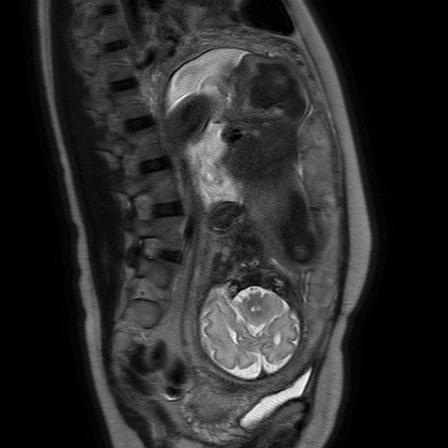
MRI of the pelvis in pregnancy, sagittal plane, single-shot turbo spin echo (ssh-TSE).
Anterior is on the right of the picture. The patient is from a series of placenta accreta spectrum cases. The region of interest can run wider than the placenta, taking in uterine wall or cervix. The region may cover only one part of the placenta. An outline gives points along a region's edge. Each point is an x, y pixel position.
Placental region of interest: outline 315,106 301,125 303,162 327,206 328,234 311,272 305,340 286,369 262,383 243,386 219,380 201,368 192,369 187,410 204,422 228,414 254,391 276,390 298,379 321,339 337,284 340,177 335,138.
The region spans about 70% of the picture's height. It takes up about 4% of the picture's area.